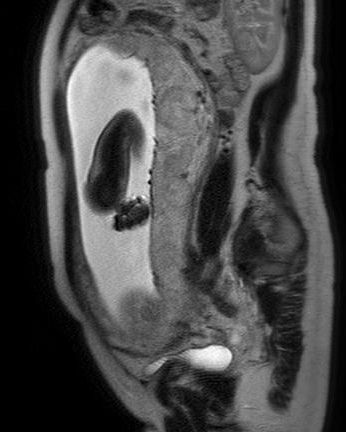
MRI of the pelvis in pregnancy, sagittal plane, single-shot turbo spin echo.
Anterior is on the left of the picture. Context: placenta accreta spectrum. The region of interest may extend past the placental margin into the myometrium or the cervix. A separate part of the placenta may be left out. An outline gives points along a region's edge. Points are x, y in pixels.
Position of the region of interest for placenta accreta: outline 143,29 166,37 201,73 218,121 189,222 189,276 194,302 207,326 204,336 181,350 165,350 172,314 157,286 151,263 159,119 150,65 106,40 114,34.
- The region is at most about 20% as thick as it is long.